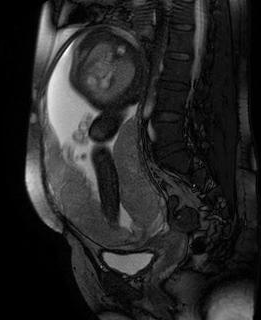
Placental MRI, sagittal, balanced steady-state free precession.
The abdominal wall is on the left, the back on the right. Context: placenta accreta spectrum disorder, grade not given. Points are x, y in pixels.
Position of the maternal bowel: (81, 16).
Position of the maternal vertebral body: (170, 84).
Position of the umbilical cord: (79, 138).
Position of the placenta: (92, 212).
Position of the rectum or sigmoid colon: (191, 218) and (181, 285).
Position of the cervix: (170, 243).